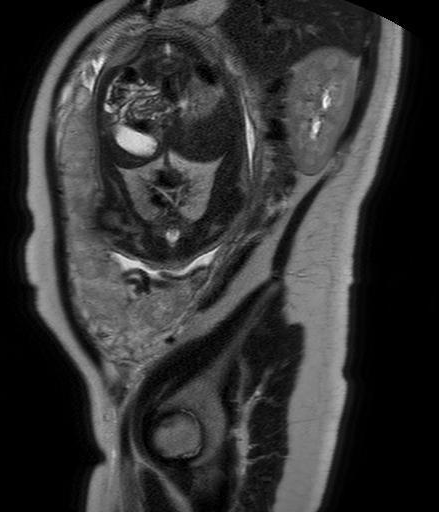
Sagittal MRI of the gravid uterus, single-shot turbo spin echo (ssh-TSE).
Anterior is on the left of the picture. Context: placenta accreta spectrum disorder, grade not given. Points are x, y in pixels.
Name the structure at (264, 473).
Gluteal muscle.
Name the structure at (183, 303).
Placenta.
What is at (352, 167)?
Subcutaneous fat.
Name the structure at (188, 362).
Iliopsoas muscle.
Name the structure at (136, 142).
Fetal trunk.